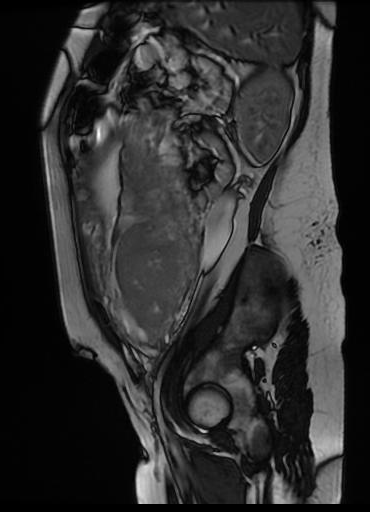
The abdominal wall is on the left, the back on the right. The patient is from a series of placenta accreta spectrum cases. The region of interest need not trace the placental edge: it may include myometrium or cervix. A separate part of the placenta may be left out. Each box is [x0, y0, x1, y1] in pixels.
MRI of the pelvis in pregnancy, sagittal plane, BTFE (balanced gradient echo).
Region of interest for placenta accreta: box [108, 113, 203, 345].
Measurements: From top to bottom the region covers roughly 45% of the picture.